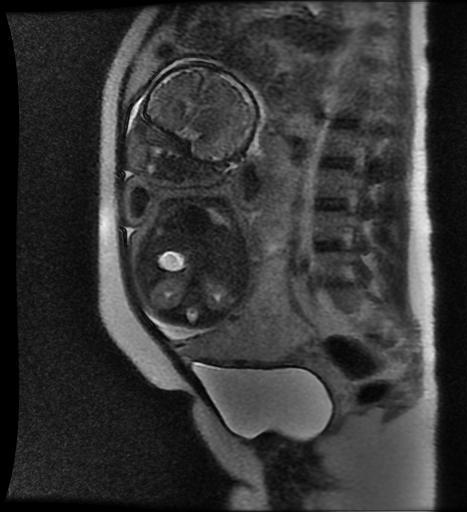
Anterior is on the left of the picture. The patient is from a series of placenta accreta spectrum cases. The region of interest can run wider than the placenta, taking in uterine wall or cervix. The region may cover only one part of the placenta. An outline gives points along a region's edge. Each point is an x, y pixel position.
Sagittal MRI of the gravid uterus, single-shot TSE.
Position of the region of interest for placenta accreta: outline (272, 111) (288, 128) (298, 156) (291, 289) (299, 313) (316, 331) (317, 346) (308, 357) (279, 367) (247, 368) (185, 359) (171, 346) (229, 326) (249, 307) (256, 288) (261, 262) (256, 219) (264, 206) (269, 175) (261, 131).
- At its thickest the region measures about 25% of its long extent.
- From top to bottom the region covers roughly 50% of the picture.